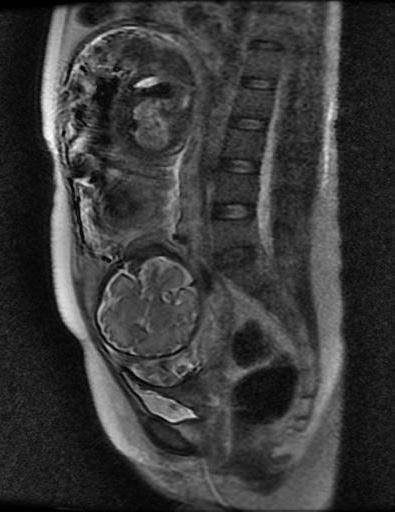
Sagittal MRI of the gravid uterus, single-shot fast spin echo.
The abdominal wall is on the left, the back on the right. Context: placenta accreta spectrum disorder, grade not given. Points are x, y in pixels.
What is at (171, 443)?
Pubic bone.
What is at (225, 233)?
Maternal vertebral body.
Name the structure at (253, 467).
Rectum or sigmoid colon.
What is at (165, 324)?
Fetal brain.
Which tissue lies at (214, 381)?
Cervix.